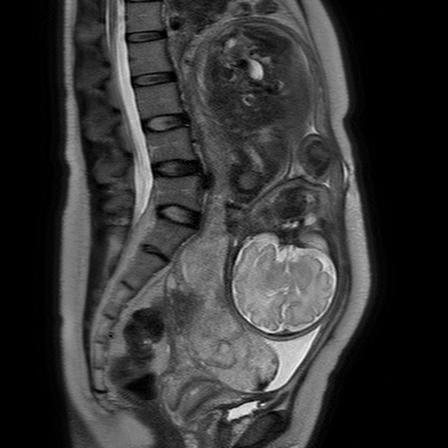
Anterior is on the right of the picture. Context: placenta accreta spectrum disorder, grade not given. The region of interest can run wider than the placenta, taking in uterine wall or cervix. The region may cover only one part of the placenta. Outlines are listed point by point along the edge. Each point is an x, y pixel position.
Placental MRI, sagittal, single-shot turbo spin echo (ssh-TSE).
Placenta accreta region of interest: outline (190, 81) (190, 102) (210, 166) (212, 196) (208, 215) (196, 237) (182, 250) (167, 279) (172, 358) (164, 382) (167, 401) (183, 420) (214, 402) (255, 391) (271, 379) (276, 369) (275, 354) (241, 327) (229, 313) (222, 294) (228, 239) (223, 230) (222, 209) (227, 197) (226, 164).
Measurements: The region takes up about 7% of the picture's area. From top to bottom the region covers roughly 75% of the picture.